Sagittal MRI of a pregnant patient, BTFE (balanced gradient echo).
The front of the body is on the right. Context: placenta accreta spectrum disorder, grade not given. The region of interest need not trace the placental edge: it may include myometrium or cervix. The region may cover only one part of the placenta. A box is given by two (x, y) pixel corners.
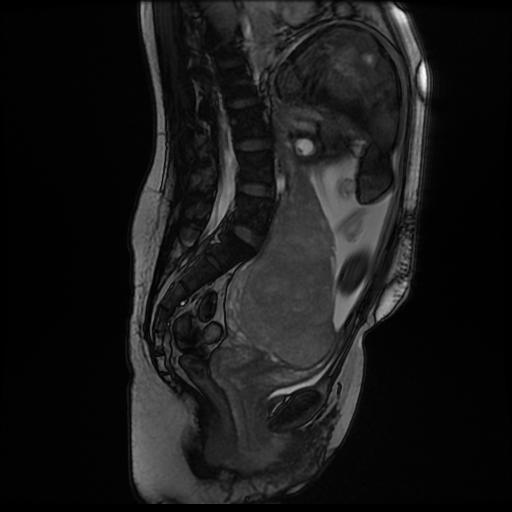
The placenta accreta region of interest is at most about 45% as thick as it is long.
Position of the placenta accreta region of interest: box (212, 155)-(337, 392).